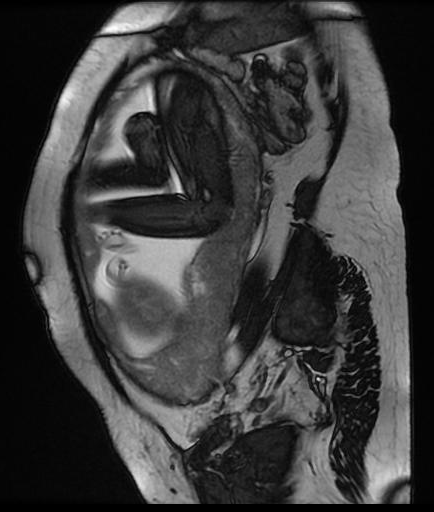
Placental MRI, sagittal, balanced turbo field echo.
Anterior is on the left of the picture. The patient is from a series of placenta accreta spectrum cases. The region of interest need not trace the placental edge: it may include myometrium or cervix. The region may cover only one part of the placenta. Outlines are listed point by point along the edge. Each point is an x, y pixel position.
- The placenta accreta region of interest spans about 65% of the picture's height.
Position of the placenta accreta region of interest: outline (208, 71) (233, 93) (250, 125) (258, 182) (248, 254) (220, 381) (201, 400) (179, 404) (141, 385) (112, 357) (99, 329) (79, 257) (77, 226) (81, 221) (97, 249) (94, 290) (112, 315) (124, 350) (138, 360) (147, 357) (171, 339) (176, 319) (190, 302) (184, 284) (189, 268) (207, 243) (237, 217) (226, 118).